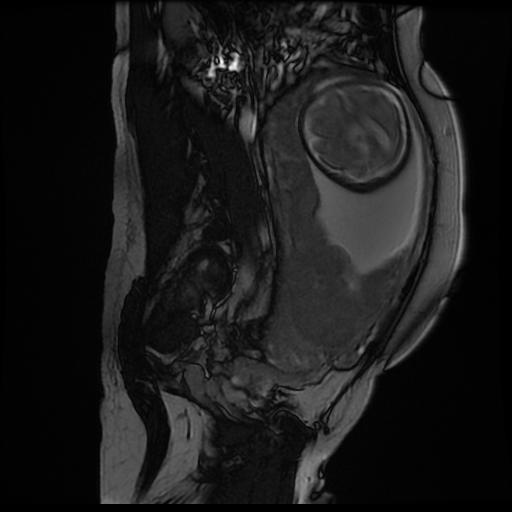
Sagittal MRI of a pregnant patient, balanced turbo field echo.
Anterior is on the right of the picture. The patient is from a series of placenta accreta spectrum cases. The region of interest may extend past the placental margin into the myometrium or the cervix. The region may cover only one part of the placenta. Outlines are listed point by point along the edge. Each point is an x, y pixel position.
The region of interest for placenta accreta spans about 60% of the picture's height.
{"region of interest for placenta accreta": "outline (309, 74) (268, 111) (262, 150) (279, 276) (267, 317) (269, 356) (281, 369) (313, 373) (344, 370) (359, 358) (398, 299) (426, 231) (424, 224) (385, 273) (348, 282) (349, 263) (325, 244) (314, 221) (315, 192) (292, 127)"}